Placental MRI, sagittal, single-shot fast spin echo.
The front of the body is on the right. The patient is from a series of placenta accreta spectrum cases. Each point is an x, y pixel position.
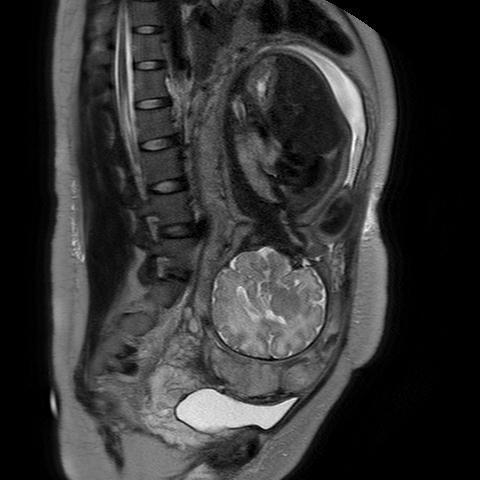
Maternal vertebral body: (160, 165).
Fetal trunk: (302, 168).
Maternal bladder: (205, 413).